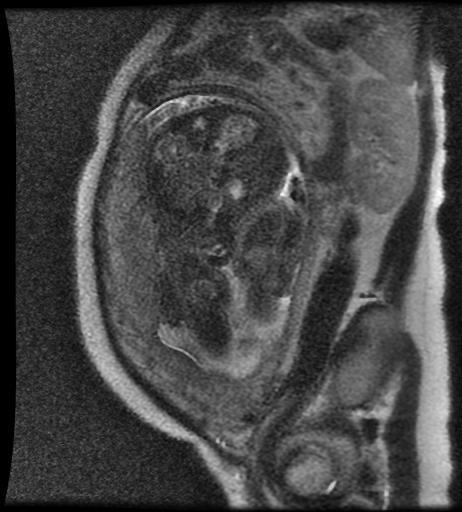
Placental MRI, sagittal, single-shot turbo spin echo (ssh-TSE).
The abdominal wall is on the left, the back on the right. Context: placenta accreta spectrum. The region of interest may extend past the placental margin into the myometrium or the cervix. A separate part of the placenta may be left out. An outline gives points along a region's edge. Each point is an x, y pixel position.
Placenta accreta region of interest: outline 115,166 148,215 156,260 155,331 201,370 220,374 246,377 281,347 283,378 263,415 227,424 201,411 164,385 126,342 104,278 106,198.
Measurements: The region fills about 6% of the picture.